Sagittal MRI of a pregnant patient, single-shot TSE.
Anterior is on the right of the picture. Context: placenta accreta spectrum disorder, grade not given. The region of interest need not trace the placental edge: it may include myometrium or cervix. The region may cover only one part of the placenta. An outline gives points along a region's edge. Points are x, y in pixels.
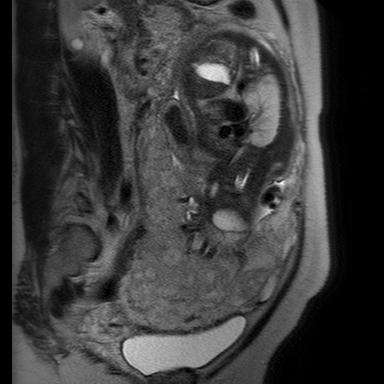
{"region of interest for placenta accreta": "outline (149, 115) (143, 117) (136, 151) (143, 220) (120, 295) (115, 304) (100, 307) (99, 327) (109, 341) (131, 334) (197, 330) (259, 305) (273, 294) (296, 230) (301, 152) (285, 199) (273, 215) (257, 223) (247, 249) (220, 260) (196, 261) (185, 248) (186, 195) (161, 131)"}
The region fills about 13% of the picture.